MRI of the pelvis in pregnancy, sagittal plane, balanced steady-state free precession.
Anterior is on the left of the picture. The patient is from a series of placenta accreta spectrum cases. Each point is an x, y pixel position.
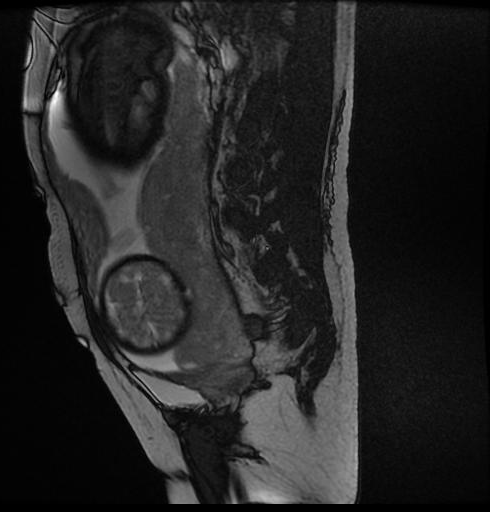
Position of the fetal trunk: (86, 114).
Position of the placenta: (172, 215).
Position of the amniotic fluid: (124, 241).
Position of the cervix: (239, 349).